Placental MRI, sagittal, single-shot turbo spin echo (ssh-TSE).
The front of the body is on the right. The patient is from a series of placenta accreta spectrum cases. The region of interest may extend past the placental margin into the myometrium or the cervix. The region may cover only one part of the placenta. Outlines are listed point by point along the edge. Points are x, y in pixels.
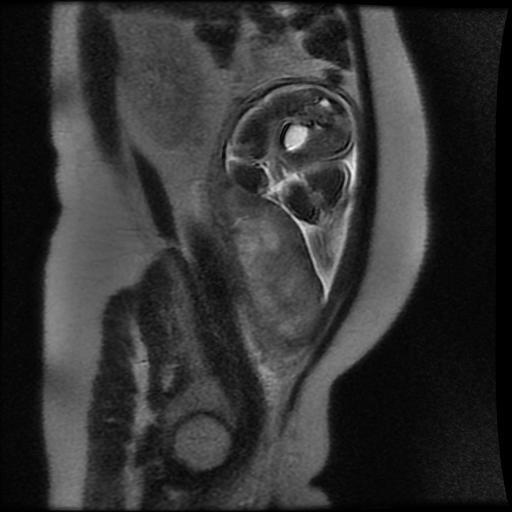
{"placental region of interest": "outline (215, 180) (209, 186) (246, 321) (257, 349) (280, 364) (313, 336) (321, 285) (280, 205)"}
The region fills about 5% of the picture. From top to bottom the region covers roughly 35% of the picture.